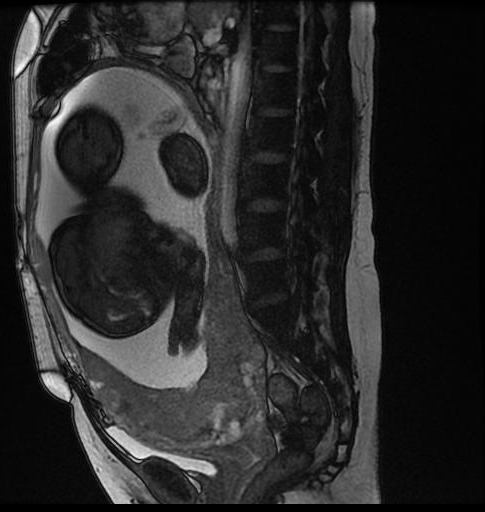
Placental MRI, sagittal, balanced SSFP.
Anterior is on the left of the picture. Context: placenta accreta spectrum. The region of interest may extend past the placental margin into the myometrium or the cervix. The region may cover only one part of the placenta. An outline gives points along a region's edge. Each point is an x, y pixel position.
- The region of interest for placenta accreta fills about 8% of the picture.
- From top to bottom the region covers roughly 45% of the picture.
Position of the region of interest for placenta accreta: outline 28,228 47,257 49,285 73,341 144,388 163,390 198,385 209,361 212,230 266,351 270,461 239,471 155,448 99,409 58,343 30,265.